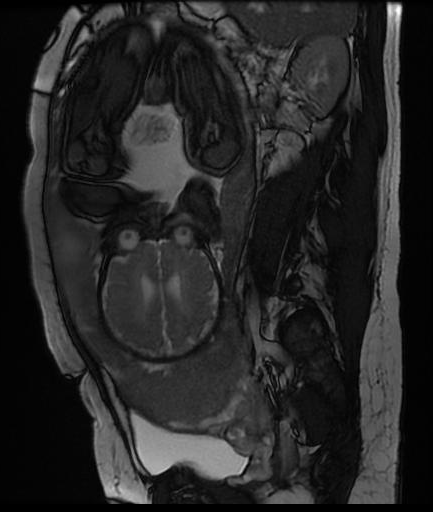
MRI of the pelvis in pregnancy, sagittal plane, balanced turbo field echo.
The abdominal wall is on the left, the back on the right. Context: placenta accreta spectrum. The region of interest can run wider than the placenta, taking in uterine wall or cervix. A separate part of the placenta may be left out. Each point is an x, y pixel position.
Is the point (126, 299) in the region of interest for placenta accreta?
No, it is outside.
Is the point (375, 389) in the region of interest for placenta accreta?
No, it lies outside the region.
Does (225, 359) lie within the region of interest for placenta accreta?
Yes.